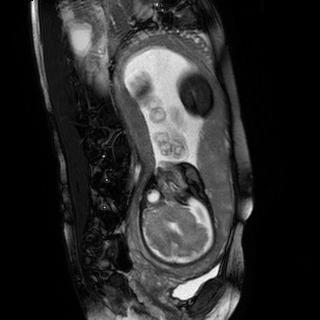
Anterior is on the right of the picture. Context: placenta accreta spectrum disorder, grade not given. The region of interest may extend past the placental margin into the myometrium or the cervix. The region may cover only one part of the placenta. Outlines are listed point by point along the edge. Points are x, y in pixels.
Sagittal MRI of a pregnant patient, balanced turbo field echo.
The placental region of interest spans about 70% of the picture's height.
Placental region of interest: outline 205,64 200,64 212,84 215,106 199,136 198,160 213,204 217,239 202,261 183,268 166,267 152,260 141,244 138,203 144,180 154,165 153,155 149,133 135,102 124,87 115,86 117,107 143,161 127,219 127,237 135,276 150,292 169,290 211,269 219,261 232,226 234,192 224,98.